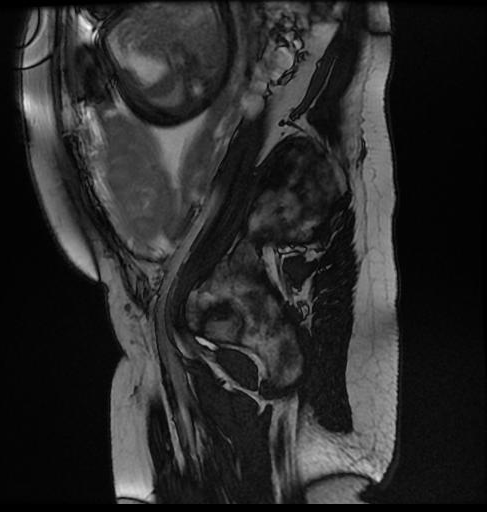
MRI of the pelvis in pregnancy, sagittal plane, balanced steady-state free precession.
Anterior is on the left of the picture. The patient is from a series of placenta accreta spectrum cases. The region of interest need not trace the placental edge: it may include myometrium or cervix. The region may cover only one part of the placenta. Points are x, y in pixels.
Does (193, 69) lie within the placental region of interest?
No.
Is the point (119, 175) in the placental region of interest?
Yes, it is inside.
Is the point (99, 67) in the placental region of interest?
No.